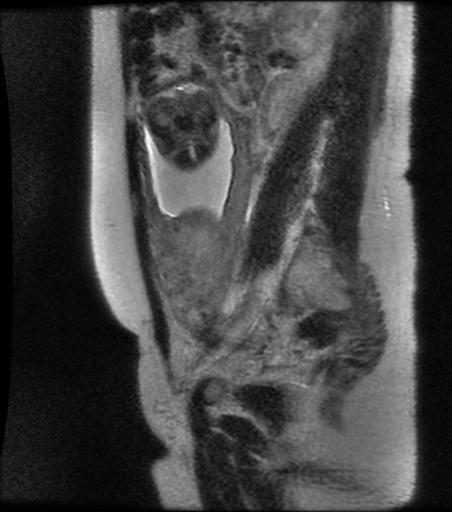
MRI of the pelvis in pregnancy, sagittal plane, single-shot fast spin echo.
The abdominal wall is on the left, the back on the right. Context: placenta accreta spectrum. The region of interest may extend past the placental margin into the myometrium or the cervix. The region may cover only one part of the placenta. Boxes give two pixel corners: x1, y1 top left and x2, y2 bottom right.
Position of the placental region of interest: box x1=147 y1=208 x2=244 y2=336.
- The region takes up about 4% of the picture's area.